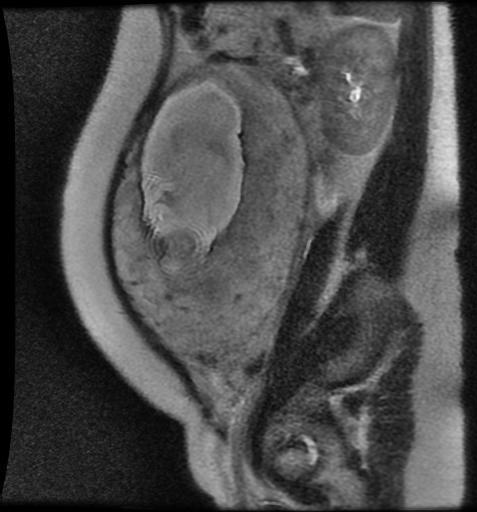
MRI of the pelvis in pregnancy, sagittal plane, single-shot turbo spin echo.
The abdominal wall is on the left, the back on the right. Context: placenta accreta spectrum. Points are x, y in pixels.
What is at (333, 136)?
Maternal kidney.
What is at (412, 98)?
Paraspinal muscle.
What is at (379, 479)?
Gluteal muscle.
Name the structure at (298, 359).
Iliopsoas muscle.
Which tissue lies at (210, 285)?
Placenta.